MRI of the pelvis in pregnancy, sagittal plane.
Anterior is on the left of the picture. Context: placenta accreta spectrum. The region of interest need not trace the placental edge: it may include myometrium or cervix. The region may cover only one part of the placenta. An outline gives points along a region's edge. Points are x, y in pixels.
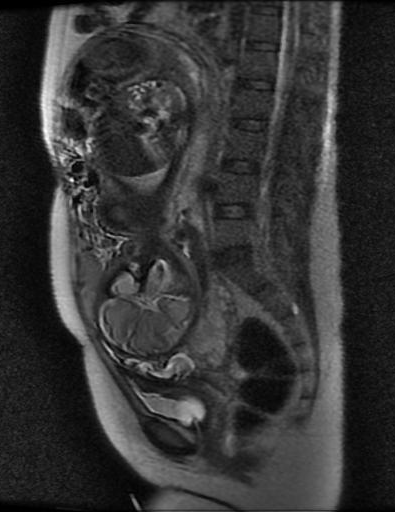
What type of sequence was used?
Single-shot turbo spin echo (ssh-TSE).
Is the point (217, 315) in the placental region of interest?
Yes, it lies within the region.
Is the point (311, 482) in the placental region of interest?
No, it lies outside the region.
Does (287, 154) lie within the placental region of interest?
No.
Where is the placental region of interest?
Placental region of interest: outline 205,64 220,88 221,107 216,140 206,162 200,193 209,255 234,318 234,343 229,357 229,372 234,390 233,395 224,403 193,386 194,363 189,356 189,344 208,296 206,258 185,195 193,148 204,110.